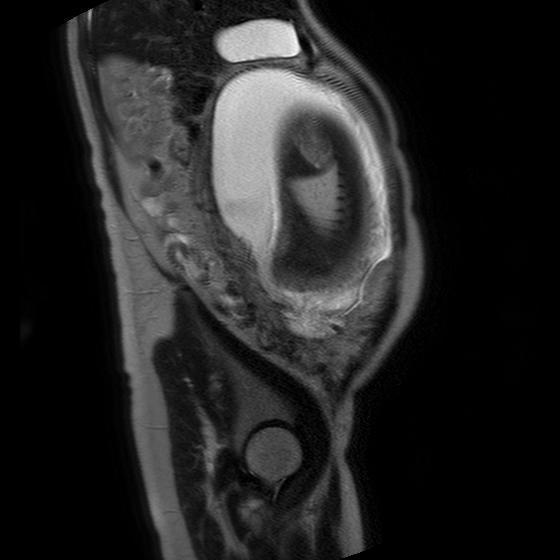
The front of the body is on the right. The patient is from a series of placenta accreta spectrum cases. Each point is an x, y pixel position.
Placental MRI, sagittal, single-shot turbo spin echo.
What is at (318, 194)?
Fetal trunk.
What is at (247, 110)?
Amniotic fluid.
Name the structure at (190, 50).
Maternal bowel.
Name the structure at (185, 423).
Gluteal muscle.